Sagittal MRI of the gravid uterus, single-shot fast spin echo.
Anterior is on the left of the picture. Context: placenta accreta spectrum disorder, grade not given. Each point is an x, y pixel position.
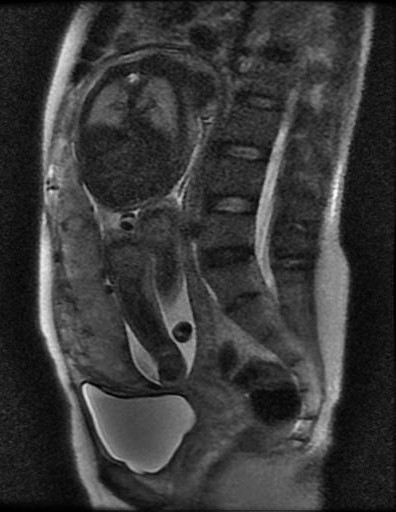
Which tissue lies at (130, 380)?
Myometrium.
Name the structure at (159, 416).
Maternal bladder.
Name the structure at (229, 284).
Maternal vertebral body.
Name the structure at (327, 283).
Subcutaneous fat.